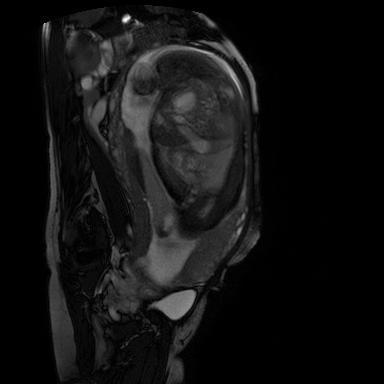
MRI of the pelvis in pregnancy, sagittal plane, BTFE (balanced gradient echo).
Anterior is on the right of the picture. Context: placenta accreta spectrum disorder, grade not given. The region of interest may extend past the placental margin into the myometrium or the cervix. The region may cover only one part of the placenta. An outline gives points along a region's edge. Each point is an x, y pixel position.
Position of the placenta accreta region of interest: outline (115, 118) (109, 125) (109, 145) (134, 215) (135, 229) (135, 243) (128, 258) (126, 281) (136, 293) (147, 295) (188, 288) (205, 282) (238, 237) (245, 219) (243, 211) (239, 206) (203, 239) (185, 267) (169, 285) (157, 286) (149, 281) (137, 269) (134, 259) (142, 253) (149, 242) (150, 220) (140, 189) (128, 167) (120, 121).
The region takes up about 3% of the picture's area.